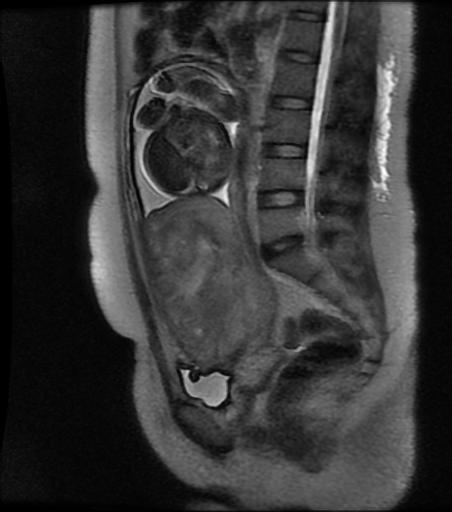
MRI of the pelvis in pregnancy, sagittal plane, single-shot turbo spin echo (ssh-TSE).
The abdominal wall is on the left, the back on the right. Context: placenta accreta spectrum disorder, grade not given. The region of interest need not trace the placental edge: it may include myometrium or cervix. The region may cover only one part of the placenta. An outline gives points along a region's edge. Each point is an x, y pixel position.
Position of the placental region of interest: outline 235,185 243,188 246,227 272,285 276,313 256,354 239,366 207,370 169,327 154,297 139,226 182,198 212,197 230,209.
At its thickest the region measures about 60% of its long extent. It takes up about 7% of the picture's area.